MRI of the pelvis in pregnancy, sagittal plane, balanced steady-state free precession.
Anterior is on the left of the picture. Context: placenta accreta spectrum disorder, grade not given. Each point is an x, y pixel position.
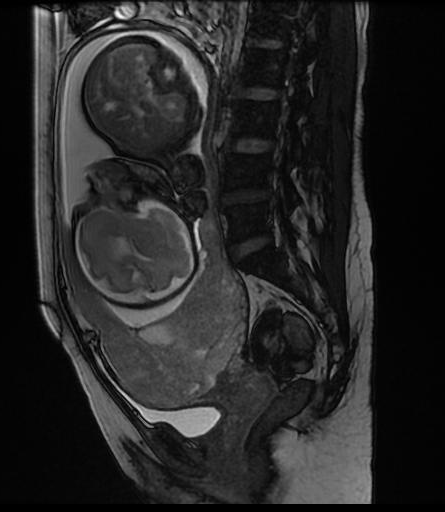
Maternal vertebral body: (257, 119) and (241, 172).
Fetal brain: (104, 223) and (118, 271).
Placenta: (176, 389).
Cervix: (233, 433).